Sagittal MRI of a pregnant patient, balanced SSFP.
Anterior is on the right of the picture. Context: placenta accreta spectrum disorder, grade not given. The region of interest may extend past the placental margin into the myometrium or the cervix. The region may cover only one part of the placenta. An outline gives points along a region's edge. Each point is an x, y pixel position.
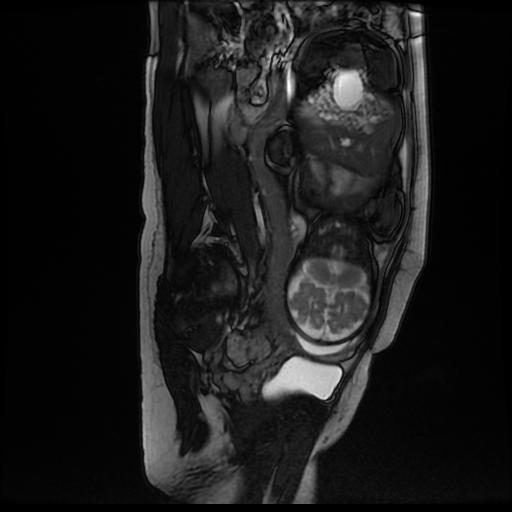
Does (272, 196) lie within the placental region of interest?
Yes, it lies within the region.
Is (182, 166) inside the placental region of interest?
No, it is outside.
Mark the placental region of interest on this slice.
Placental region of interest: outline 281,69 273,76 273,100 249,132 246,150 269,231 263,290 270,325 271,345 278,356 301,353 287,327 282,301 283,268 290,251 288,213 284,193 261,161 260,151 265,134 283,112 285,83.